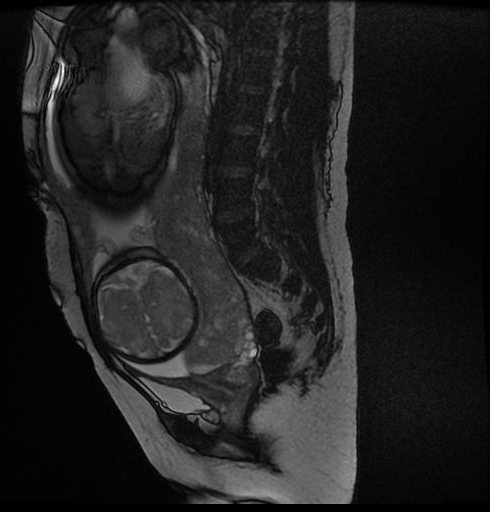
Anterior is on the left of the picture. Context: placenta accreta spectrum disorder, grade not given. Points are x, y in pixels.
MRI of the pelvis in pregnancy, sagittal plane, balanced SSFP.
Position of the fetal trunk: (131, 123) and (125, 192).
Position of the placenta: (190, 170).
Position of the fetal brain: (123, 308).
Position of the subcutaneous fat: (324, 465).